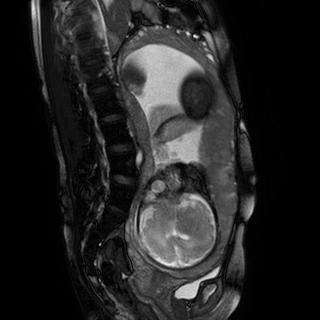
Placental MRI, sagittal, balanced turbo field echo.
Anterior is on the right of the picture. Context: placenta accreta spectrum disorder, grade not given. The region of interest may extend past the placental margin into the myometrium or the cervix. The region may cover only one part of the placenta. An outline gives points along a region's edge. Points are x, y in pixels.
From top to bottom the placenta accreta region of interest covers roughly 70% of the picture.
{"placenta accreta region of interest": "outline 207,71 206,74 214,84 216,93 205,122 201,159 208,171 210,186 215,199 220,228 219,241 211,258 200,265 180,271 155,268 133,253 137,287 142,294 153,302 173,287 179,286 188,280 192,281 211,270 231,231 236,197 234,114 226,94 216,79"}